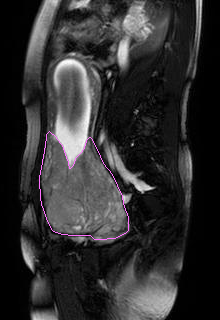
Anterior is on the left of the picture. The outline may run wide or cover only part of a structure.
MRI of the pelvis in pregnancy, sagittal plane, balanced turbo field echo, with an outline drawn in.
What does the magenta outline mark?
The placenta accreta region of interest. It takes up about 9% of the picture's area.